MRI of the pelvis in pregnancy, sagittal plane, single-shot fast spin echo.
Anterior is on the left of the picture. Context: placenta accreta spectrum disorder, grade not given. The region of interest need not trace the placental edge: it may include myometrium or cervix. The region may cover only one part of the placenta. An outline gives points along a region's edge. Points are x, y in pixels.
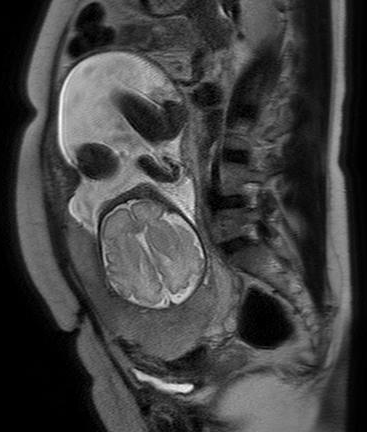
The region of interest for placenta accreta fills about 7% of the picture.
Region of interest for placenta accreta: outline 67,213 90,237 104,284 126,306 178,311 208,281 213,254 231,270 243,282 221,340 235,343 243,353 233,368 164,375 136,364 106,330 70,264 61,232.